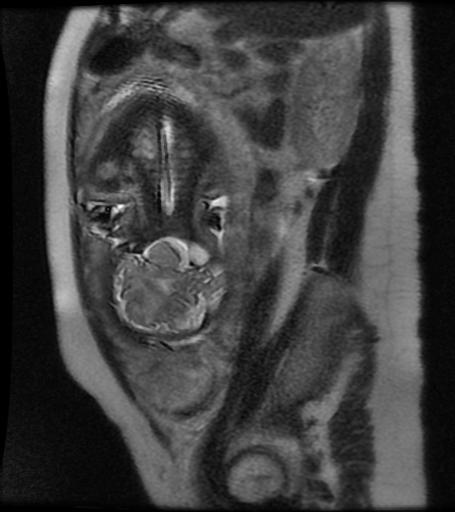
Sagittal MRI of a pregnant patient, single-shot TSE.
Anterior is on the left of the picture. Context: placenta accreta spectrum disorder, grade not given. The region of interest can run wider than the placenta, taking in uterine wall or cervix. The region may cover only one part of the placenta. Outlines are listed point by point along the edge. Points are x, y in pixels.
{"region of interest for placenta accreta": "outline (240, 193) (249, 198) (246, 299) (233, 367) (207, 411) (179, 419) (147, 404) (118, 371) (96, 318) (83, 244) (95, 237) (108, 244) (107, 280) (118, 331) (139, 347) (189, 350) (220, 322) (228, 299) (230, 258) (225, 230) (230, 206)"}
The region spans about 45% of the picture's height. It fills about 5% of the picture.